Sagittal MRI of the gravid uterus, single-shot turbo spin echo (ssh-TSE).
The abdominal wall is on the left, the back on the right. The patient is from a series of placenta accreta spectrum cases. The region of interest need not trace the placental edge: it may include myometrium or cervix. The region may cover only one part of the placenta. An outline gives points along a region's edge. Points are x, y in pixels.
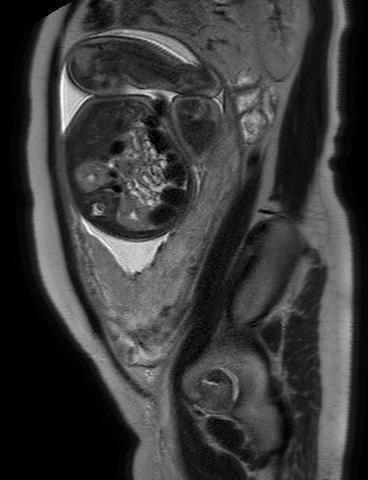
Position of the placenta accreta region of interest: outline 229,90 244,152 238,185 190,286 185,314 169,335 161,358 151,365 132,363 121,353 90,293 76,249 73,205 82,224 107,246 130,279 151,269 187,222 222,161.
The region takes up about 8% of the picture's area. From top to bottom the region covers roughly 55% of the picture.